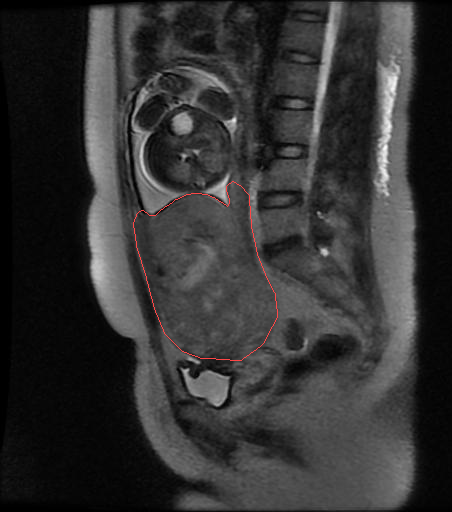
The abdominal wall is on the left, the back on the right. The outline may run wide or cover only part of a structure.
MRI of the pelvis in pregnancy, sagittal plane, single-shot TSE, with an outline drawn in.
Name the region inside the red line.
The region of interest for placenta accreta. It takes up about 7% of the picture's area. At its thickest the region measures about 65% of its long extent.